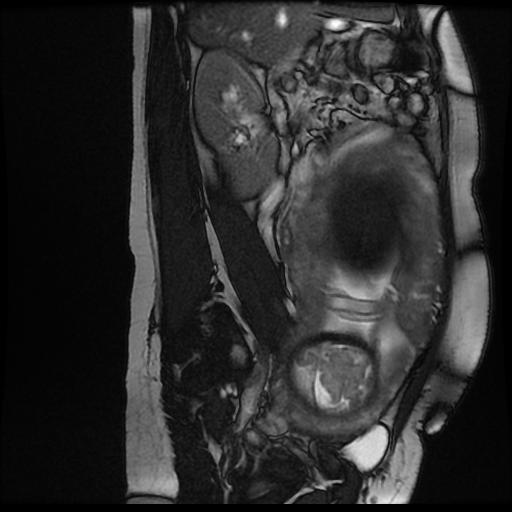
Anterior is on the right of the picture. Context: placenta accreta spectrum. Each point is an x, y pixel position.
MRI of the pelvis in pregnancy, sagittal plane, balanced steady-state free precession.
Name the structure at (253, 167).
Maternal kidney.
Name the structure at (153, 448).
Subcutaneous fat.
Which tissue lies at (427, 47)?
Maternal bowel.
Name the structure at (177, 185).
Paraspinal muscle.
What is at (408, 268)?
Placenta.